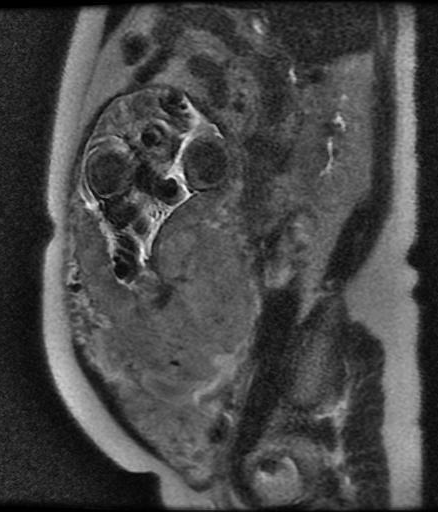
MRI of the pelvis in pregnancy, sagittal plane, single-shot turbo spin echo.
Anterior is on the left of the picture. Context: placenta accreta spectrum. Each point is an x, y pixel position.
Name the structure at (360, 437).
Gluteal muscle.
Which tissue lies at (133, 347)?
Placenta.
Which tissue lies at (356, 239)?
Paraspinal muscle.
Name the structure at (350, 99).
Maternal kidney.
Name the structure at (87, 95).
Subcutaneous fat.